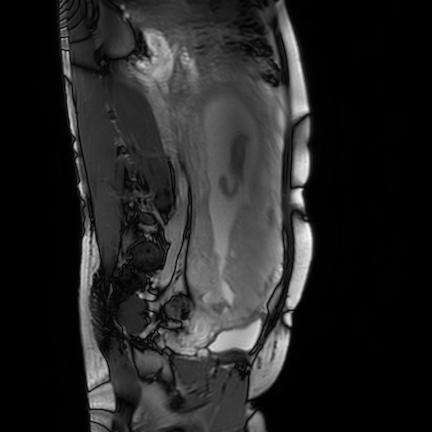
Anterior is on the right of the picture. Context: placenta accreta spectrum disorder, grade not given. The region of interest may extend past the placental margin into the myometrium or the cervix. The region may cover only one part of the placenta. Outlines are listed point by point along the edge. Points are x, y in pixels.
Placental MRI, sagittal, balanced steady-state free precession, slices from one side toward the other.
Image 1: placental region of interest, outline 265,158 250,201 241,207 232,222 226,278 237,292 235,307 226,304 219,291 206,206 207,183 201,173 193,172 185,268 193,300 188,324 193,337 204,345 218,330 236,326 262,311 281,278 279,180.
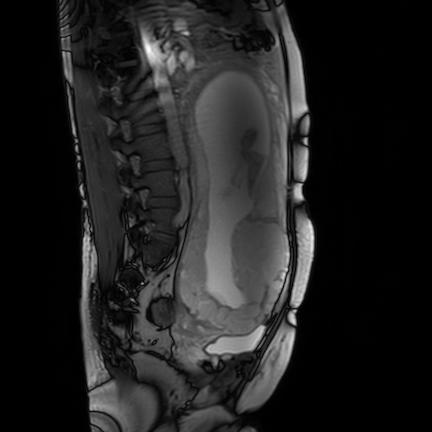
Image 2: region of interest, outline 273,158 251,211 237,226 233,246 235,276 251,302 241,309 219,307 205,292 204,162 193,190 189,223 174,279 175,317 170,332 176,342 200,349 219,336 249,333 273,309 289,266 285,182 281,163.
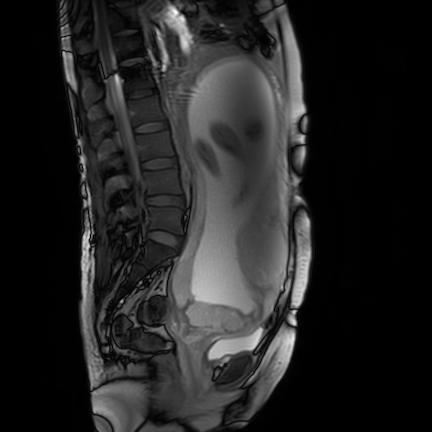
Image 3: region of interest, outline 272,166 266,185 239,233 240,258 265,299 260,307 251,311 242,311 223,304 197,305 189,299 191,257 200,235 204,210 199,172 198,174 194,188 192,224 169,275 165,320 165,325 170,330 193,345 223,336 241,335 255,328 266,318 277,294 283,289 289,239 278,201 278,181.
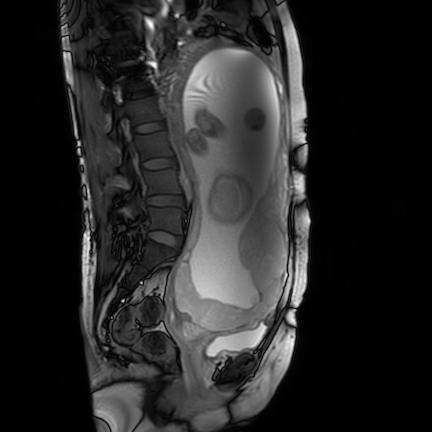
Image 4: region of interest, outline 280,170 275,172 260,205 240,235 240,257 260,292 260,300 253,308 237,309 202,299 196,293 189,274 189,255 200,219 197,194 194,199 181,258 165,289 167,329 179,343 194,347 213,335 248,329 258,324 276,303 286,282 288,244 289,186.
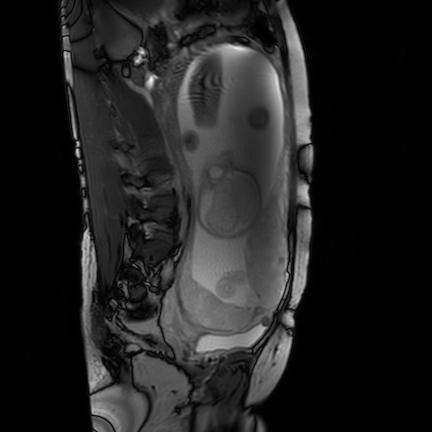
Image 5: region of interest, outline 278,194 274,194 257,218 247,246 247,269 261,302 249,307 216,299 192,280 185,251 159,318 168,342 180,344 193,341 205,331 243,328 274,306 288,280 289,259 289,208.
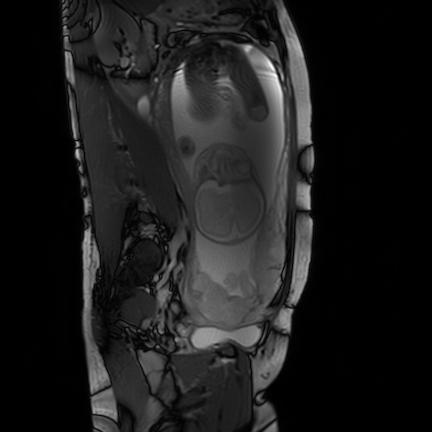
Image 6: region of interest, outline 272,210 251,258 257,285 253,296 228,297 218,284 196,269 193,252 185,261 180,289 189,311 187,321 229,330 262,319 266,302 281,284 279,276 285,257 284,242.
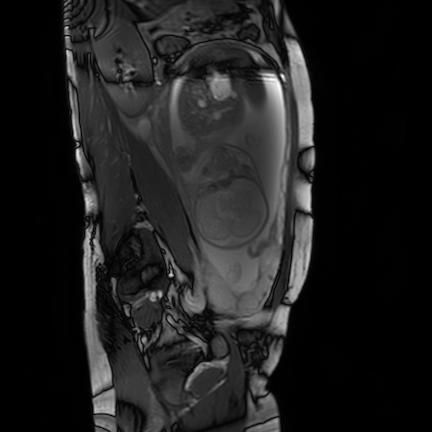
Image 7: region of interest, outline 276,222 266,241 258,282 247,293 231,290 199,251 203,293 211,311 221,316 236,318 248,315 261,307 278,275 283,249.